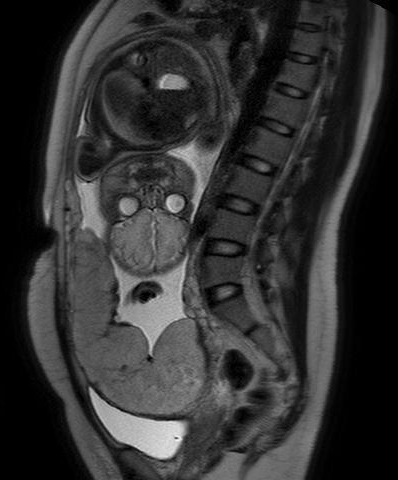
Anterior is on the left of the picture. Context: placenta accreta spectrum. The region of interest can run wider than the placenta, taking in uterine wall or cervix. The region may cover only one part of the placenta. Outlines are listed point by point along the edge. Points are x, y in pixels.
Placental MRI, sagittal, single-shot turbo spin echo (ssh-TSE).
The placenta accreta region of interest takes up about 8% of the picture's area. From top to bottom the region covers roughly 40% of the picture.
Placenta accreta region of interest: outline (85, 228) (112, 271) (110, 323) (136, 329) (150, 358) (174, 322) (190, 318) (208, 324) (226, 386) (224, 410) (145, 417) (114, 404) (85, 375) (67, 335) (63, 305) (64, 242).